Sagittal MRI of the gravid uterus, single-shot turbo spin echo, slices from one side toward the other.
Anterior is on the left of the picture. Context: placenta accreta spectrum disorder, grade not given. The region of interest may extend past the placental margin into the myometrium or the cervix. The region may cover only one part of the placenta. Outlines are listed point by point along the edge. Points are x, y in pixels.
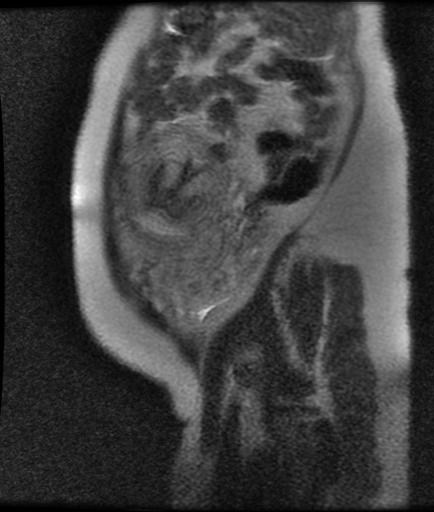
Image 1: placenta accreta region of interest, outline 243,195 248,226 238,274 226,294 183,310 141,288 115,243 120,215 143,227 191,232 219,221.
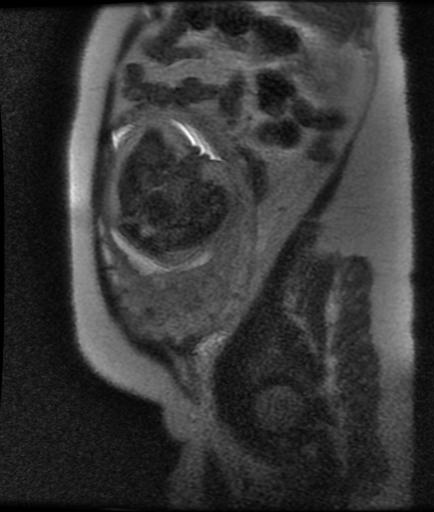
Image 2: region of interest, outline 248,188 255,238 248,290 213,332 186,346 150,343 121,315 105,268 100,207 124,258 140,274 156,276 210,264 213,246 238,217.
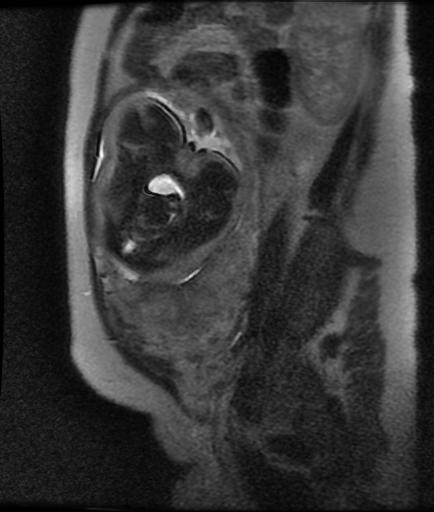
Image 3: region of interest, outline 249,200 256,212 254,260 233,329 232,363 222,380 198,387 134,351 105,292 99,260 106,257 120,279 143,285 192,280 238,229.
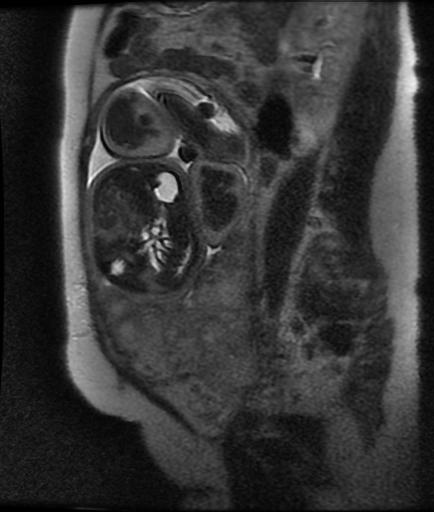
Image 4: region of interest, outline 257,208 251,242 267,332 263,378 248,398 236,400 206,400 187,381 145,382 119,360 104,325 101,285 140,304 175,306.
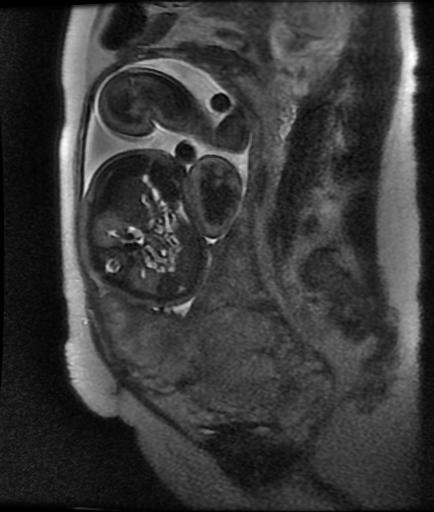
Image 5: region of interest, outline 252,199 250,236 262,284 291,328 321,355 336,390 305,433 275,432 267,424 206,428 172,411 106,355 94,318 92,294 98,292 118,292 167,316 189,313 207,284 217,244.
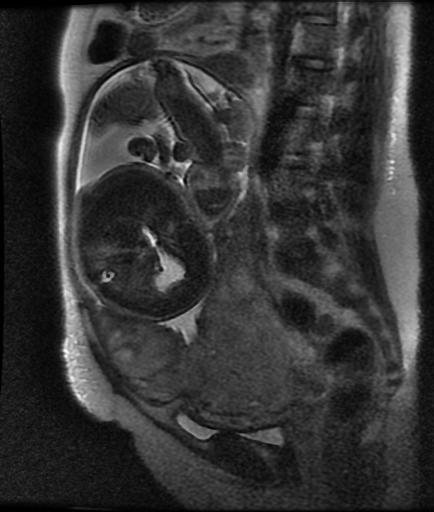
Image 6: region of interest, outline 253,185 255,257 271,304 290,332 333,370 316,409 256,430 211,423 184,404 143,400 124,384 86,302 198,342 221,271 221,223.
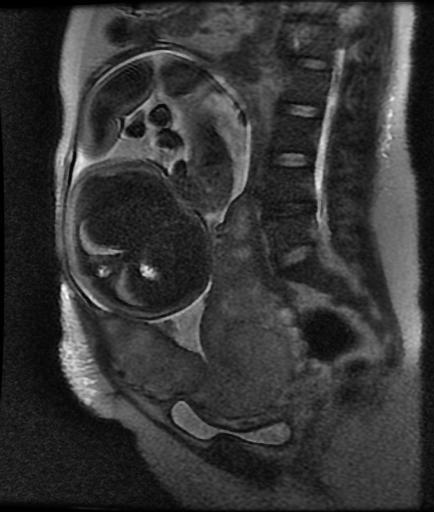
Image 7: region of interest, outline 250,191 268,265 298,314 306,352 331,376 316,418 303,428 279,420 232,429 198,413 186,398 154,400 123,377 90,315 98,308 150,326 207,363 199,331 215,243 229,205.
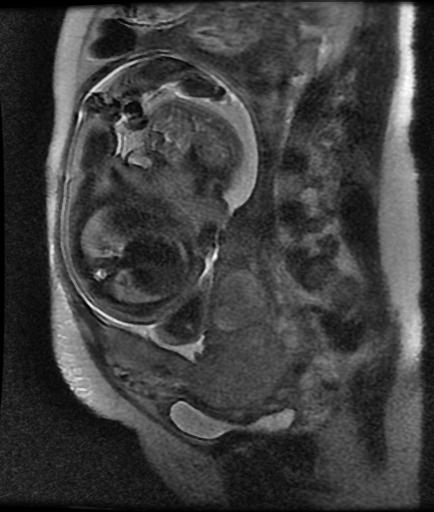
Image 8: region of interest, outline 267,192 273,195 285,269 312,333 297,383 278,407 235,418 189,398 154,397 129,385 107,366 96,322 194,362 206,339 222,232 238,209.
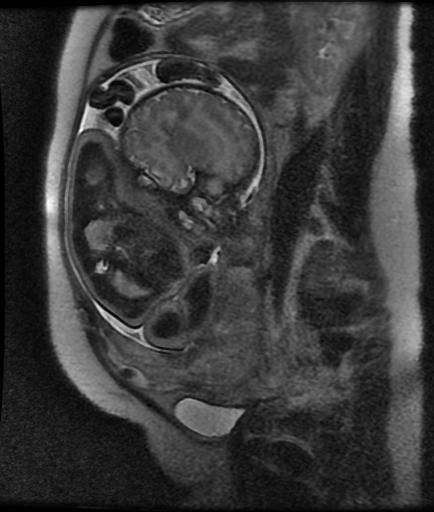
Image 9: region of interest, outline 274,164 260,266 267,386 210,397 151,392 127,382 110,367 95,314 118,335 157,351 184,351 197,341 216,317 223,244.
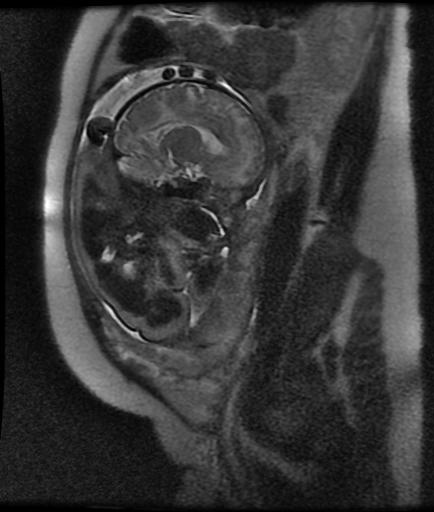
Image 10: region of interest, outline 278,167 260,284 229,366 201,390 160,385 132,370 101,331 100,319 131,342 167,344 194,330 225,279 247,213.
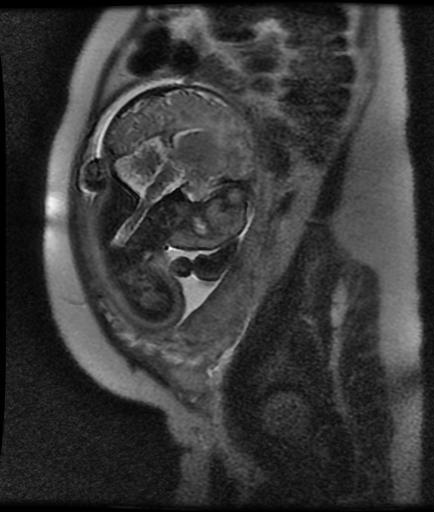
Image 11: region of interest, outline 265,167 272,174 271,242 238,333 212,364 195,366 160,354 153,348 185,326 241,248.
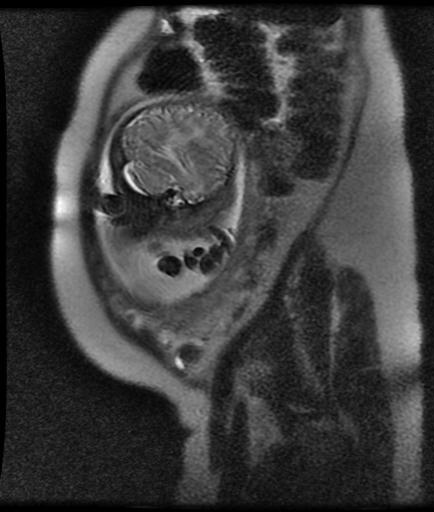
Image 12: region of interest, outline 248,144 252,145 267,201 272,234 248,289 207,349 172,349 113,301 107,263 124,288 147,302 171,303 198,296 218,276 234,246 242,215.